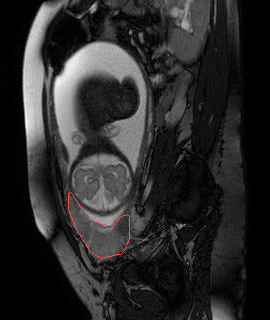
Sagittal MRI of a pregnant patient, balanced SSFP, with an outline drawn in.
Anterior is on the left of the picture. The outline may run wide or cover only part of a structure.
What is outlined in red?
The placenta accreta region of interest. It is at most about 40% as thick as it is long. It takes up about 2% of the picture's area.